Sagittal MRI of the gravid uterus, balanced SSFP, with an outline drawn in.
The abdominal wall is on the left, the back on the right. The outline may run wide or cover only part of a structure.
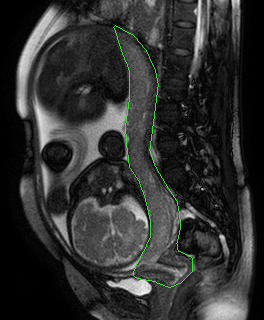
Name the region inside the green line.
The placenta accreta region of interest. It takes up about 8% of the picture's area.